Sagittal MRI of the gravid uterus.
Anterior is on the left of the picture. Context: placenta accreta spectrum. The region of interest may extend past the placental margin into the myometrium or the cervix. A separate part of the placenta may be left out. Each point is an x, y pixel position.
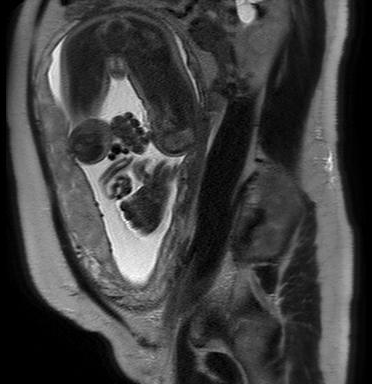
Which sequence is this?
Single-shot TSE.
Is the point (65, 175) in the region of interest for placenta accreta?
Yes, it lies within the region.
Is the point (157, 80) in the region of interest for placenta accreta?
No, it lies outside the region.
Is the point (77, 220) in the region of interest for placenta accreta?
Yes, it is inside.